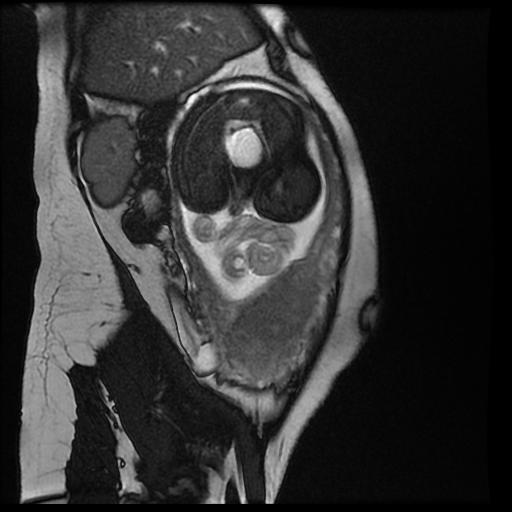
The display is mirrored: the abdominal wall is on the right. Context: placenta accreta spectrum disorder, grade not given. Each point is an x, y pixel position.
Sagittal MRI of a pregnant patient, balanced turbo field echo.
Maternal kidney: (101, 164).
Subcutaneous fat: (78, 243), (351, 298) and (72, 325).
Placenta: (300, 296).
Iliopsoas muscle: (195, 416).